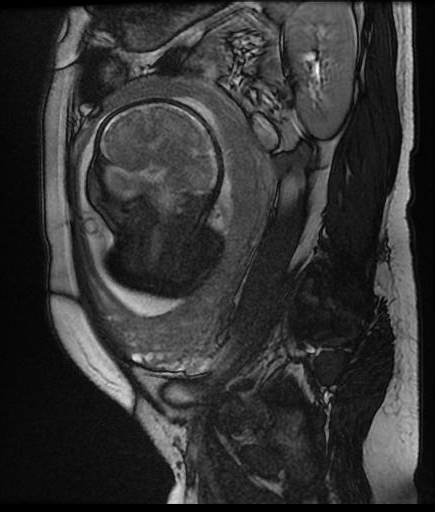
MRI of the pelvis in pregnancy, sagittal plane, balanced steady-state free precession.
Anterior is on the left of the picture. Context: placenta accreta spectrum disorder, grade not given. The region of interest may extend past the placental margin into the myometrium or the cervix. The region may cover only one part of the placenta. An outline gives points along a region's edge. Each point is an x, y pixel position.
Placental region of interest: outline 145,77 206,78 223,87 251,126 275,175 270,220 217,335 215,360 185,374 146,369 123,356 101,324 87,280 86,260 105,295 131,314 151,319 188,302 212,279 226,254 235,218 235,184 223,133 210,105 194,95 157,95 134,99 101,114 106,98.
Measurements: From top to bottom the region covers roughly 60% of the picture. It fills about 7% of the picture.